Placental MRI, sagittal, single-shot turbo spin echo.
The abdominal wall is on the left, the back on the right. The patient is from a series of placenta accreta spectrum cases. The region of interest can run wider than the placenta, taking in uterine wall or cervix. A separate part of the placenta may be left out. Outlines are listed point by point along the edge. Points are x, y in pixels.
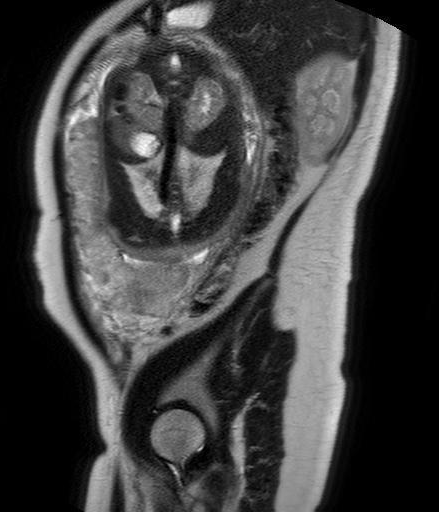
Placental region of interest: outline (90, 115) (99, 144) (101, 224) (115, 251) (132, 265) (189, 268) (202, 261) (186, 304) (145, 344) (96, 326) (81, 297) (62, 181) (63, 146).
Measurements: The region fills about 5% of the picture.